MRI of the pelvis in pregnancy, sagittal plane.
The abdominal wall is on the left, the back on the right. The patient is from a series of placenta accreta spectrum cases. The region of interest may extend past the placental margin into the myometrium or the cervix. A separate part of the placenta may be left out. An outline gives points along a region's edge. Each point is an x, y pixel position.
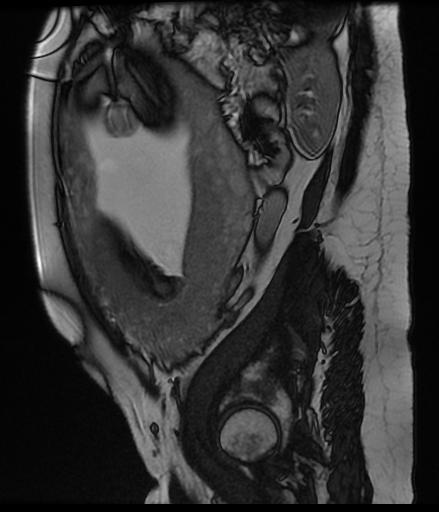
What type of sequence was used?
Balanced steady-state free precession.
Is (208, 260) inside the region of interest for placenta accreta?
Yes, it is inside.
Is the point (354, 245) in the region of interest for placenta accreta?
No, it is outside.
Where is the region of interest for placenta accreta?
Region of interest for placenta accreta: outline 168,55 203,80 221,107 257,207 218,322 200,348 172,369 149,363 108,317 82,274 71,226 92,212 107,250 146,299 162,306 187,287 185,252 194,216 191,118.